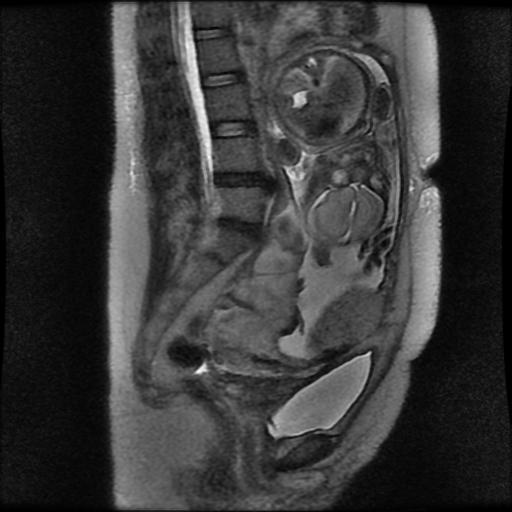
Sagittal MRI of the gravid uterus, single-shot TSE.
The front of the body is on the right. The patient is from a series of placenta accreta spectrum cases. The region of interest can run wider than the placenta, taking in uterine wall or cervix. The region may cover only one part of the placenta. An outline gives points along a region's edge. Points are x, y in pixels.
From top to bottom the region of interest for placenta accreta covers roughly 45% of the picture. It fills about 7% of the picture.
Position of the region of interest for placenta accreta: outline 277,180 264,234 220,301 210,333 212,383 225,408 242,412 291,397 385,312 381,291 345,287 320,311 309,353 280,355 275,340 290,326 294,272 306,239 291,194.